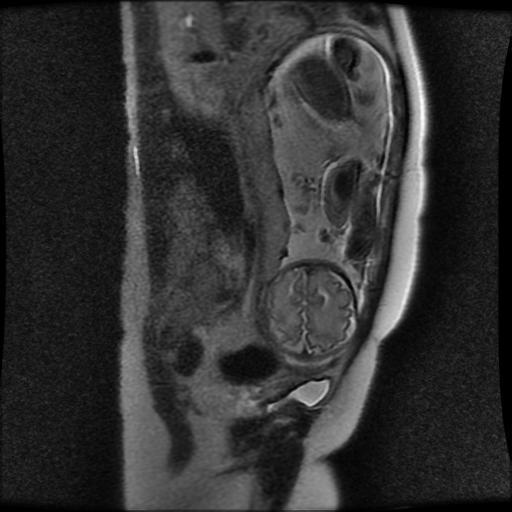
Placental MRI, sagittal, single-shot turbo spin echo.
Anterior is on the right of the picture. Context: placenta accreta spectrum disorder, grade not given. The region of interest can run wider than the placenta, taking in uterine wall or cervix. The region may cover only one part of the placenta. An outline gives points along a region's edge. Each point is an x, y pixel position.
Position of the placenta accreta region of interest: outline (254, 83) (241, 104) (242, 140) (253, 181) (264, 249) (254, 307) (278, 269) (290, 225) (271, 161) (271, 143) (262, 99).
Measurements: The region fills about 2% of the picture. From top to bottom the region covers roughly 45% of the picture.